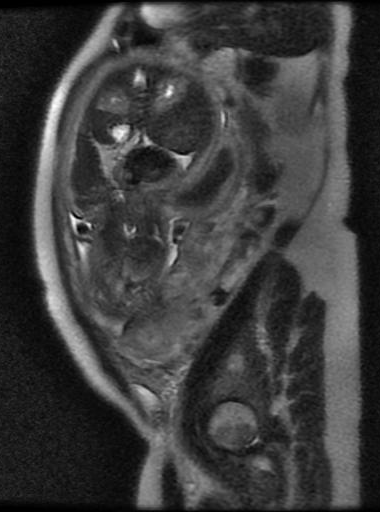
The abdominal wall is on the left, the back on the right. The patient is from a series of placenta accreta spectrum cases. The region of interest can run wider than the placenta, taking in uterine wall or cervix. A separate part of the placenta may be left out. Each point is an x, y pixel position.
Sagittal MRI of the gravid uterus, single-shot turbo spin echo (ssh-TSE).
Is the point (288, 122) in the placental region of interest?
No.
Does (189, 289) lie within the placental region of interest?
Yes, it lies within the region.
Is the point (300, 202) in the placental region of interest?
No, it lies outside the region.